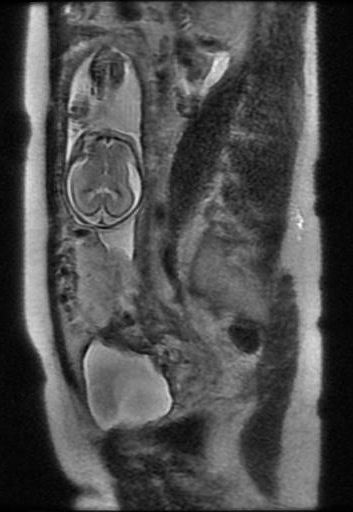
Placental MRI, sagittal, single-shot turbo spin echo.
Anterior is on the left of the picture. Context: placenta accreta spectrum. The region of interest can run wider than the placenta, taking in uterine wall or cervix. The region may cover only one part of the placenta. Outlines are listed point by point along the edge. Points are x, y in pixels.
- The placental region of interest is at most about 30% as thick as it is long.
Position of the placental region of interest: outline (161, 87) (169, 132) (165, 196) (154, 209) (159, 226) (157, 251) (190, 322) (210, 346) (219, 367) (207, 390) (198, 393) (177, 394) (151, 355) (105, 345) (91, 332) (78, 332) (64, 318) (59, 302) (58, 227) (89, 229) (98, 243) (122, 251) (132, 263) (146, 179) (144, 100).